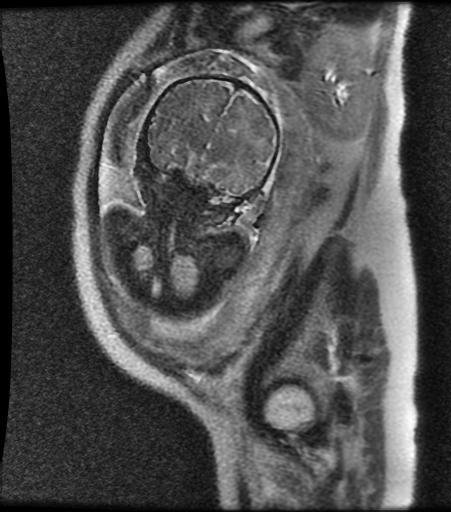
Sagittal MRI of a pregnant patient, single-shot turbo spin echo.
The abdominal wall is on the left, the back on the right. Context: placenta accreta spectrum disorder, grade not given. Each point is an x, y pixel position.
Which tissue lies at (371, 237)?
Subcutaneous fat.
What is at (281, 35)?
Maternal bowel.
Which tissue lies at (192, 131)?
Fetal brain.
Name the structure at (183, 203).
Fetal face or neck.
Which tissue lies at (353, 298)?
Gluteal muscle.